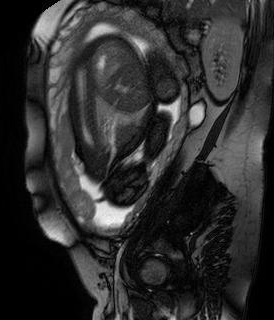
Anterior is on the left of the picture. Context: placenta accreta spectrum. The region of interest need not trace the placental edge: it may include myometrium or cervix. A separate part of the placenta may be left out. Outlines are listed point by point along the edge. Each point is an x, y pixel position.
Sagittal MRI of a pregnant patient, balanced SSFP.
- The placental region of interest takes up about 2% of the picture's area.
Placental region of interest: outline (65, 112) (71, 128) (71, 166) (82, 193) (90, 198) (95, 228) (89, 231) (65, 201) (57, 175) (51, 139) (58, 116).